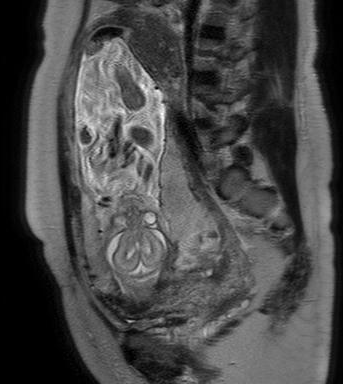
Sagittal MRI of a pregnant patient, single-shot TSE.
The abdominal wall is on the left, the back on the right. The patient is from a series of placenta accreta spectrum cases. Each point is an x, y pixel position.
{"subcutaneous fat": "(63, 23), (308, 145) and (47, 192)", "paraspinal muscle": "(274, 45) and (259, 88)", "myometrium": "(115, 298)"}